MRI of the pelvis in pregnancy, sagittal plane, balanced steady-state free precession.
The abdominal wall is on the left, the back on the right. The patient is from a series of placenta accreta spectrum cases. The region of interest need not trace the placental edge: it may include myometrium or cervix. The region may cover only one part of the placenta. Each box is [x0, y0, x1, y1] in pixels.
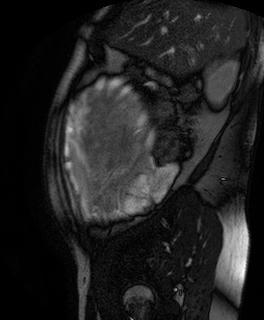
Position of the region of interest for placenta accreta: box [62, 76, 153, 222].
Measurements: The region spans about 45% of the picture's height. It takes up about 12% of the picture's area.